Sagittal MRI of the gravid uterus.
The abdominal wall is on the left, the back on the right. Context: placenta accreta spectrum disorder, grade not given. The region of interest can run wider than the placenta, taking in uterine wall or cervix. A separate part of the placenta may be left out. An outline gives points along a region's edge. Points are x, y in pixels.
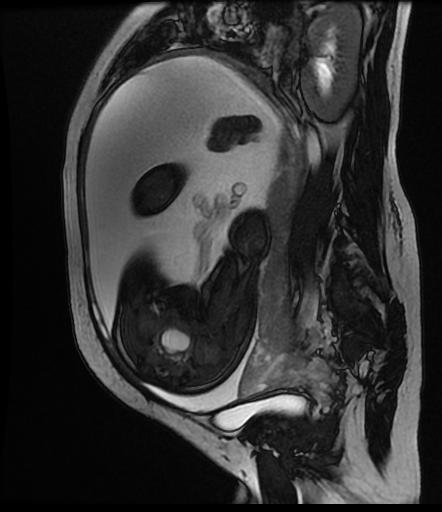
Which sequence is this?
Balanced SSFP.
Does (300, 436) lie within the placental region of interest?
No, it lies outside the region.
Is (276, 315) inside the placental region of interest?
Yes, it is inside.
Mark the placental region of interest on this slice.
Placental region of interest: outline 293,117 307,164 291,223 286,259 293,327 297,347 304,354 316,356 324,362 328,390 314,393 299,388 277,388 242,400 240,387 247,362 260,336 262,297 276,247 276,229 268,214 268,198.